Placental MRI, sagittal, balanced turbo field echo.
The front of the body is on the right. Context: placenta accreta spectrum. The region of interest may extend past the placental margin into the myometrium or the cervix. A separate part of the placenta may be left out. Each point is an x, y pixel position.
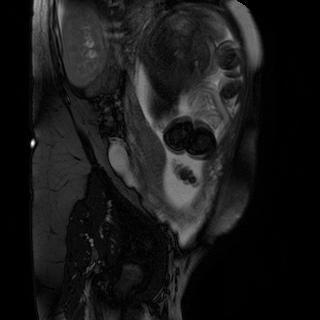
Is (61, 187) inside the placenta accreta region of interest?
No, it lies outside the region.
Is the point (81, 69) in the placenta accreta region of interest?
No, it lies outside the region.
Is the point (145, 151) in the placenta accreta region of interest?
Yes, it is inside.